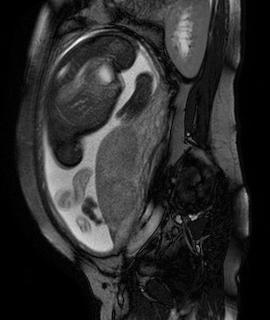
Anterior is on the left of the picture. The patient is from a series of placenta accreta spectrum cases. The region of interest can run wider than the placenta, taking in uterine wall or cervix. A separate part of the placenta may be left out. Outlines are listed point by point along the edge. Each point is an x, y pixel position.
Sagittal MRI of a pregnant patient, balanced SSFP.
Region of interest for placenta accreta: outline 131,125 166,136 152,153 147,195 138,220 126,243 120,244 114,241 97,195 98,153 112,131.
- The region spans about 35% of the picture's height.